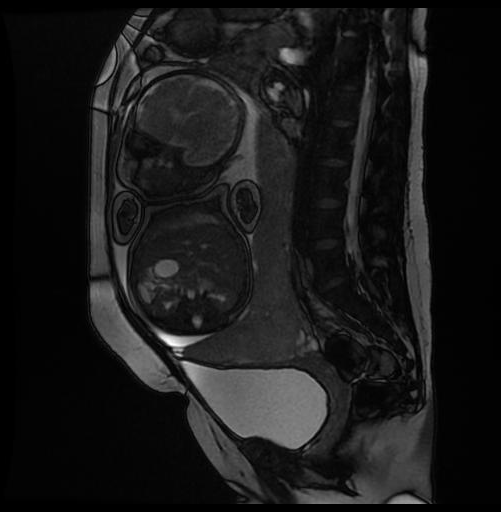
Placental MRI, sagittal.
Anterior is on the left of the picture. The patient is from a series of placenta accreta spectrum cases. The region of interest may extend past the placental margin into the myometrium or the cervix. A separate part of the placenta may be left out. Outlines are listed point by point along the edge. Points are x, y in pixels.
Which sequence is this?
Balanced steady-state free precession.
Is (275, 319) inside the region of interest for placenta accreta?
Yes, it lies within the region.
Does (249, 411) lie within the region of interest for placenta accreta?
No.
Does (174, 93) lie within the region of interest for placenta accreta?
No.
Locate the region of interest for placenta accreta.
Region of interest for placenta accreta: outline 265,113 294,152 299,177 294,212 298,300 319,348 348,386 340,399 329,398 321,385 294,368 219,366 189,360 183,350 186,344 230,325 250,307 258,265 254,240 262,215 258,146.